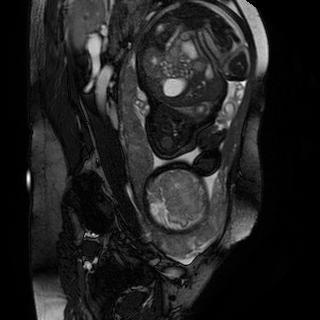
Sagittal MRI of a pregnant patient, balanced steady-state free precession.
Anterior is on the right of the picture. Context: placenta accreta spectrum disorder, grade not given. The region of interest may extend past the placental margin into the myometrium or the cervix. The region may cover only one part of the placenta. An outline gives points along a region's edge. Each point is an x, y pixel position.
The placenta accreta region of interest spans about 65% of the picture's height.
Placenta accreta region of interest: outline 125,61 119,73 117,112 122,149 134,195 148,236 154,245 172,258 188,263 212,243 221,231 225,216 225,196 221,180 220,177 213,190 209,218 193,232 169,235 157,231 149,223 142,208 142,184 152,159 135,114 134,69.